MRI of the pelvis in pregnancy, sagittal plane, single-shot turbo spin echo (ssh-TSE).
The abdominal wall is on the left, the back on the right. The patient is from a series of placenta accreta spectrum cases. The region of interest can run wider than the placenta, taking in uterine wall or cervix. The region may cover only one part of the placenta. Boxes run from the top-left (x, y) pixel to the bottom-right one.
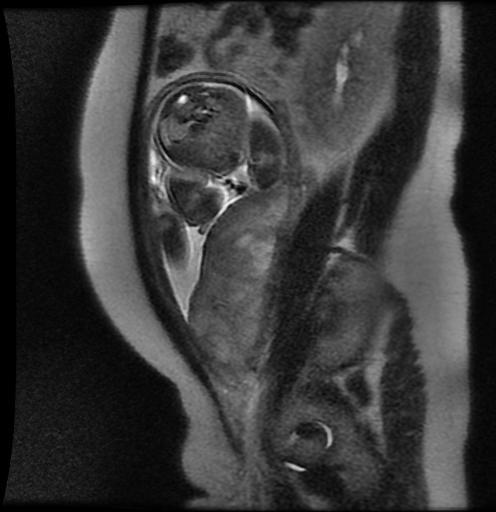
Placenta accreta region of interest: box (188, 182) to (300, 381).
Measurements: From top to bottom the region covers roughly 40% of the picture. At its thickest the region measures about 40% of its long extent.